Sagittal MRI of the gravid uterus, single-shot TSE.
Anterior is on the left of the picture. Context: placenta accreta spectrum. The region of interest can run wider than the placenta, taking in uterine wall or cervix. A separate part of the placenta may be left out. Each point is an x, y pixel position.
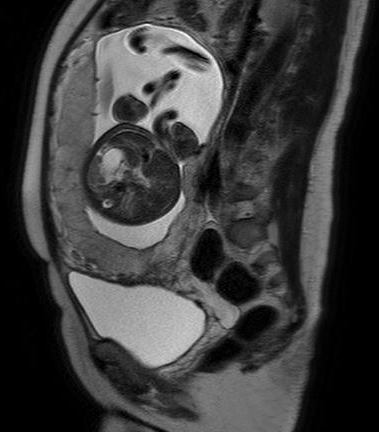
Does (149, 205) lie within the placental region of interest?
No, it is outside.
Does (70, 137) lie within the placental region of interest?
Yes, it lies within the region.
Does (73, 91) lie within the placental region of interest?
Yes, it lies within the region.